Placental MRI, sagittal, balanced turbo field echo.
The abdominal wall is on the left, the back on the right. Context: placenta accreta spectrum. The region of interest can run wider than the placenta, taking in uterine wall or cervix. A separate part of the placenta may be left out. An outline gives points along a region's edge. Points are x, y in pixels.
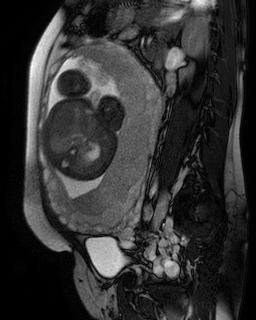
Measurements: The region of interest for placenta accreta fills about 11% of the picture.
Region of interest for placenta accreta: outline 99,42 120,44 147,67 159,88 164,109 149,172 134,211 124,229 111,235 83,234 65,226 51,209 46,189 51,174 65,187 67,197 75,200 89,195 100,188 116,159 127,104 118,78 79,48.